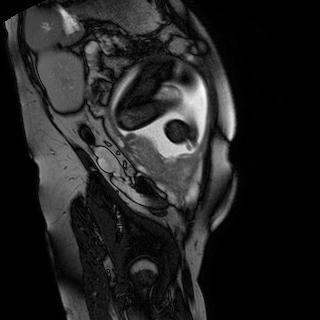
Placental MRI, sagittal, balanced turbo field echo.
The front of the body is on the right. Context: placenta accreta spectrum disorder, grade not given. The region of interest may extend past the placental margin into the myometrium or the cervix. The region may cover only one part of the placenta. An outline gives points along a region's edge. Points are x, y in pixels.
From top to bottom the region of interest for placenta accreta covers roughly 25% of the picture. At its thickest the region measures about 45% of its long extent.
Region of interest for placenta accreta: outline (142, 136) (126, 139) (125, 155) (136, 168) (155, 180) (174, 207) (178, 209) (189, 205) (197, 198) (199, 189) (201, 160) (198, 152) (175, 160) (164, 160) (150, 141).